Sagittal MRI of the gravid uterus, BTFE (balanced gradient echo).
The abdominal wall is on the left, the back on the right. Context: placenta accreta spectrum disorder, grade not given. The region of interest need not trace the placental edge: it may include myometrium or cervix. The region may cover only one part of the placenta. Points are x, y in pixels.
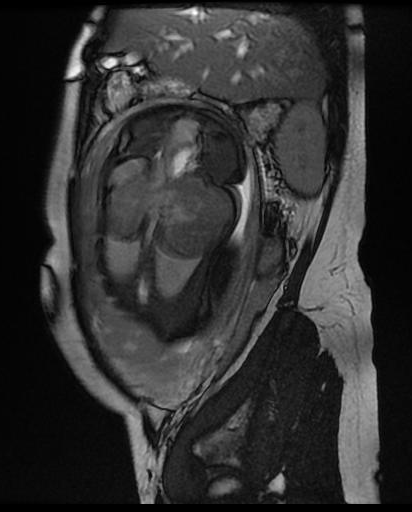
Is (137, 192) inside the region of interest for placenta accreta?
No.
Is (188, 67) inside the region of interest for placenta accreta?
No.
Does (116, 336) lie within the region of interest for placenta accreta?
Yes.